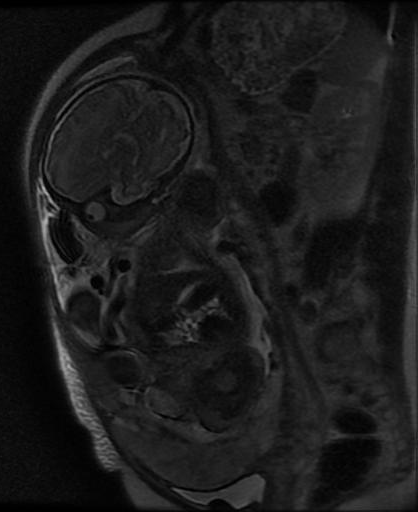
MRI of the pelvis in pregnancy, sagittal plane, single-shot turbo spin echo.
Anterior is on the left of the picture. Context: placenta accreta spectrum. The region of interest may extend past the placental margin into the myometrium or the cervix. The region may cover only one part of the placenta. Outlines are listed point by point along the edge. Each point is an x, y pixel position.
{"placenta accreta region of interest": "outline (66, 319) (83, 346) (105, 364) (124, 401) (179, 438) (211, 443) (240, 435) (254, 416) (273, 372) (292, 368) (321, 422) (311, 457) (296, 471) (243, 474) (203, 491) (185, 492) (162, 481) (117, 434) (95, 394)"}
The region fills about 6% of the picture.